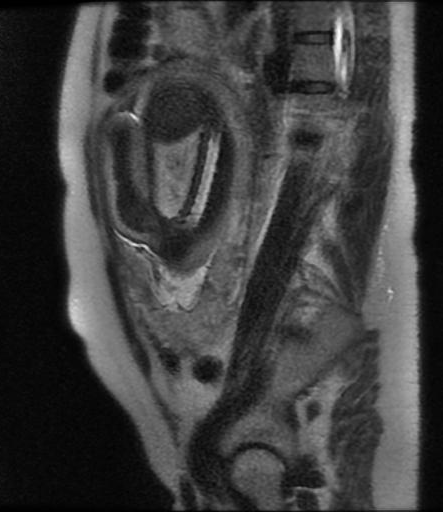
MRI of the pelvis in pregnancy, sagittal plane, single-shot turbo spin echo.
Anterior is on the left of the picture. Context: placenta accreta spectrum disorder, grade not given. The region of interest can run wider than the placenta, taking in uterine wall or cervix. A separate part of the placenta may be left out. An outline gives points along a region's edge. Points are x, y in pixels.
Position of the placenta accreta region of interest: outline 194,67 209,70 240,100 253,155 231,323 215,345 198,353 183,353 166,345 142,319 127,290 117,238 139,261 158,309 172,318 195,311 231,209 235,156 227,116 214,94 198,80.
The region takes up about 4% of the picture's area. It spans about 55% of the picture's height.